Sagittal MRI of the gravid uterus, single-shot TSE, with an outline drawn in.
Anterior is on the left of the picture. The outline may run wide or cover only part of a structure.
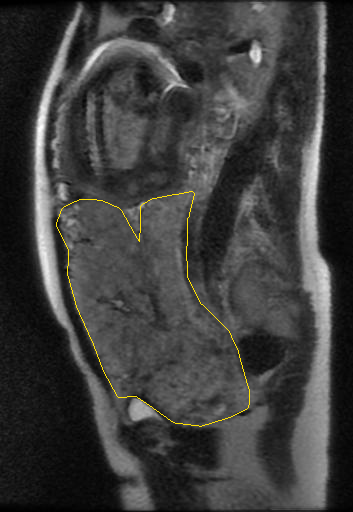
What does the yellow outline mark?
The region of interest for placenta accreta. At its thickest the region measures about 45% of its long extent. From top to bottom the region covers roughly 45% of the picture.